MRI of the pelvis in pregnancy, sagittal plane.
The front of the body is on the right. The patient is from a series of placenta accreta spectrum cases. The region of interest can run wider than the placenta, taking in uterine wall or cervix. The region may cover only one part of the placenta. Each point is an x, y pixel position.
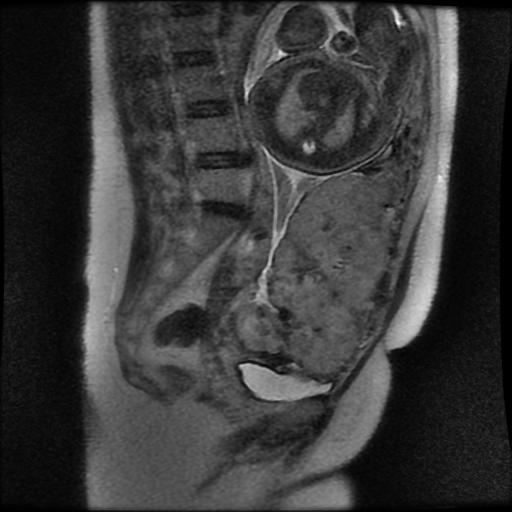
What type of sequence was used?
Single-shot TSE.
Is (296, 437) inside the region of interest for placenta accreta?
No, it lies outside the region.
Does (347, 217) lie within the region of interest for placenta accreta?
Yes, it is inside.
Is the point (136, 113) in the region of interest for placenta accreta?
No, it is outside.